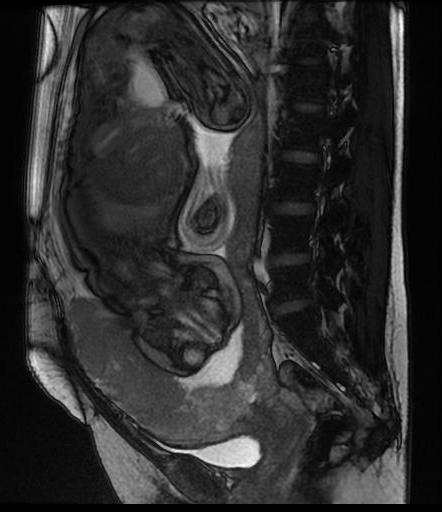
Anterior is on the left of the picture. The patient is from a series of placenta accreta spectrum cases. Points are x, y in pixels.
Placental MRI, sagittal, balanced SSFP.
Position of the maternal vertebral body: (306, 131) and (290, 233).
Position of the fetal trunk: (95, 175).
Position of the placenta: (164, 411).
Position of the cervix: (281, 436).
Position of the maternal bladder: (236, 457).